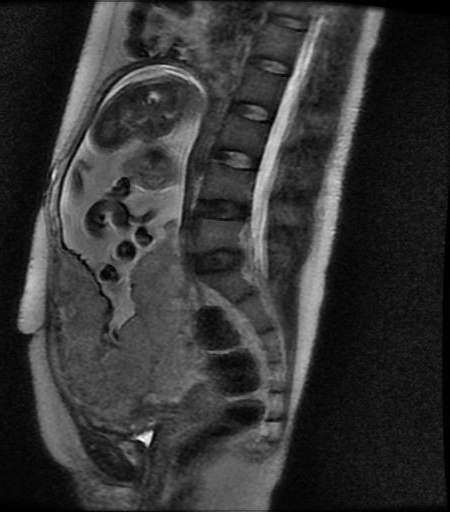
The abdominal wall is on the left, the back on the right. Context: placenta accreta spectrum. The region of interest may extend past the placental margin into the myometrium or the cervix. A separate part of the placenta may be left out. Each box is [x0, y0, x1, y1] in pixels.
Placental MRI, sagittal, single-shot turbo spin echo (ssh-TSE).
Position of the placenta accreta region of interest: box [49, 220, 219, 426].
From top to bottom the region covers roughly 40% of the picture. It fills about 9% of the picture.